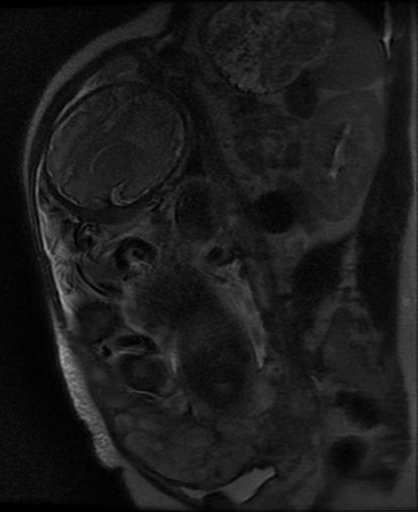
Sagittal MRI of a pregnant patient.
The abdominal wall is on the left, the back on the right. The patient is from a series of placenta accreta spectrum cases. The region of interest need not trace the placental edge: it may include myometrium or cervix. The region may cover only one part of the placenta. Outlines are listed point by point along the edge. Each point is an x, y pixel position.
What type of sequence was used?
Single-shot fast spin echo.
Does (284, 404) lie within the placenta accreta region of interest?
Yes, it is inside.
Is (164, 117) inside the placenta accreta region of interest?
No, it lies outside the region.
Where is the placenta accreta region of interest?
Placenta accreta region of interest: outline 235,195 273,253 279,317 315,397 318,432 293,460 252,466 213,488 194,488 159,475 137,457 105,411 72,334 129,390 193,414 239,419 254,398 270,339 245,271.